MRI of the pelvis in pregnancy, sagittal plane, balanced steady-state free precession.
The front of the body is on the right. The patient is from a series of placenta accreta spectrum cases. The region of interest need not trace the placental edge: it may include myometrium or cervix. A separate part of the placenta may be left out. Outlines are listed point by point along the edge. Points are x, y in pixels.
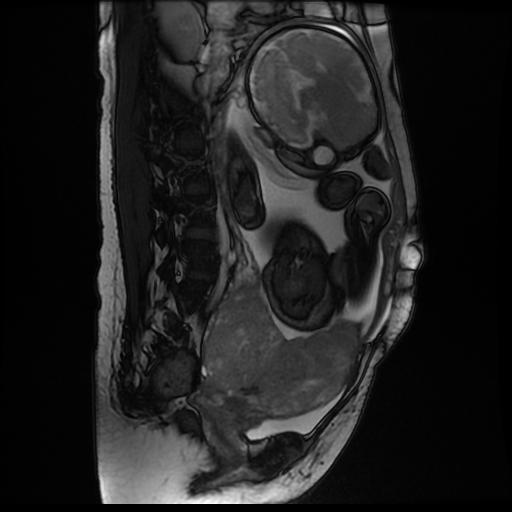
Position of the region of interest for placenta accreta: outline (241, 256) (204, 327) (202, 373) (213, 383) (201, 384) (192, 401) (216, 429) (232, 433) (332, 400) (352, 369) (361, 335) (347, 322) (289, 340).
The region takes up about 6% of the picture's area. From top to bottom the region covers roughly 35% of the picture.